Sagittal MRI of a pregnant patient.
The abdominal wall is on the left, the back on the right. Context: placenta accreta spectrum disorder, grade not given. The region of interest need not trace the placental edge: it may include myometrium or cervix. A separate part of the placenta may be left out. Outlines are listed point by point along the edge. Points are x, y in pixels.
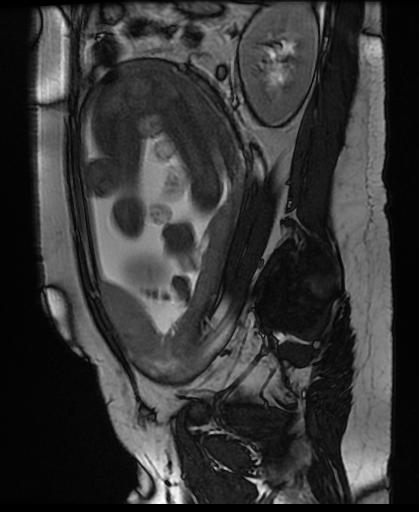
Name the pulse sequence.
BTFE (balanced gradient echo).
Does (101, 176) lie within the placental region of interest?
No, it lies outside the region.
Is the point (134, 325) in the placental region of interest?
Yes, it is inside.
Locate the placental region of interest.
Placental region of interest: outline (244, 177) (233, 237) (200, 340) (194, 377) (182, 385) (152, 377) (131, 362) (99, 286) (111, 285) (127, 293) (148, 312) (161, 334) (173, 340) (202, 273) (211, 245) (212, 222).